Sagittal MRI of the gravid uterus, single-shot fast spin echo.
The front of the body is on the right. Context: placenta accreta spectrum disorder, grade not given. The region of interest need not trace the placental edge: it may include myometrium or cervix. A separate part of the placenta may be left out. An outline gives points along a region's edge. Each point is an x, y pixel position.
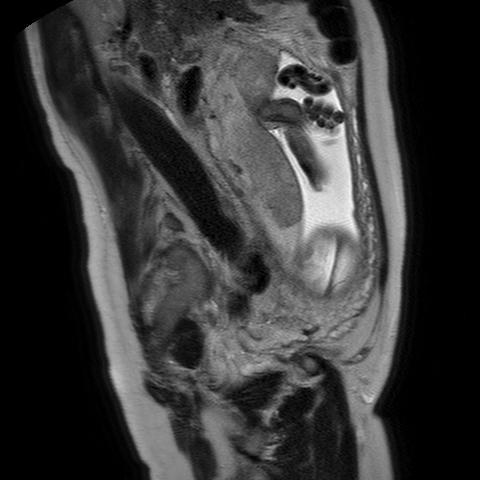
Position of the region of interest for placenta accreta: outline (269, 29) (224, 30) (209, 45) (205, 105) (211, 148) (225, 180) (284, 269) (300, 205) (284, 156) (255, 116) (271, 88) (280, 51).
The region spans about 50% of the picture's height. It is at most about 30% as thick as it is long.